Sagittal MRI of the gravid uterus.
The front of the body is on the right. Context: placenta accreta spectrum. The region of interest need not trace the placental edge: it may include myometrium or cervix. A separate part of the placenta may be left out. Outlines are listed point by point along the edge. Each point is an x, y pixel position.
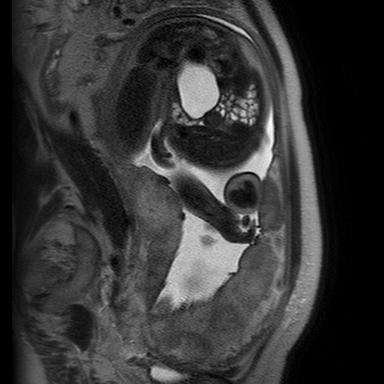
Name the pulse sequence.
Single-shot TSE.
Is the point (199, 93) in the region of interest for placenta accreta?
No.
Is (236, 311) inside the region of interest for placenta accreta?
Yes.
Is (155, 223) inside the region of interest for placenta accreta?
Yes, it is inside.
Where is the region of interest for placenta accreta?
Region of interest for placenta accreta: outline (132, 167) (116, 172) (132, 229) (112, 309) (119, 340) (183, 367) (236, 361) (276, 318) (287, 284) (287, 209) (277, 179) (269, 175) (262, 201) (262, 236) (244, 254) (242, 268) (214, 303) (153, 317) (150, 307) (173, 253) (182, 214) (175, 192) (160, 176).